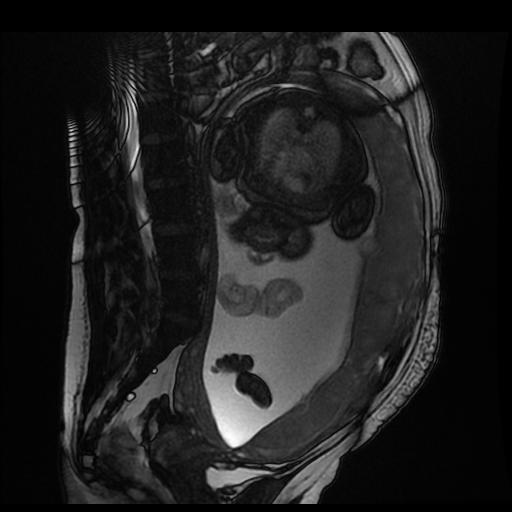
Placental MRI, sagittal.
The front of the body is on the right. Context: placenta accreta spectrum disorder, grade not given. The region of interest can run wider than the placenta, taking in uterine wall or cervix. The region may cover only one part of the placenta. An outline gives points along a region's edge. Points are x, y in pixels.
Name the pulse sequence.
Balanced steady-state free precession.
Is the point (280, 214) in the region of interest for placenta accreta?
No.
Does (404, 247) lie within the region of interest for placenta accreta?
Yes, it lies within the region.
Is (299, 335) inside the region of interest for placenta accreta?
No, it is outside.
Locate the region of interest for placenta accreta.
Region of interest for placenta accreta: outline (378, 117) (361, 126) (382, 189) (381, 222) (346, 356) (313, 394) (255, 438) (211, 442) (191, 427) (174, 428) (152, 452) (164, 469) (183, 469) (195, 459) (283, 468) (364, 404) (372, 366) (426, 266) (427, 228) (409, 149) (395, 124).